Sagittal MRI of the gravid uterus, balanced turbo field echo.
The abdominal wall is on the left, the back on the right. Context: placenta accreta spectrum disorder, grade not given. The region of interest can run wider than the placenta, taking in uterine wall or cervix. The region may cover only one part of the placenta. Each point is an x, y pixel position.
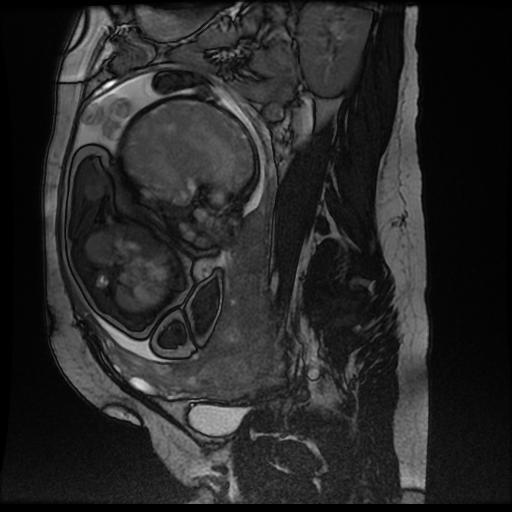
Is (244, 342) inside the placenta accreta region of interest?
Yes.
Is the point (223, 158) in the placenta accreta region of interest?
No, it lies outside the region.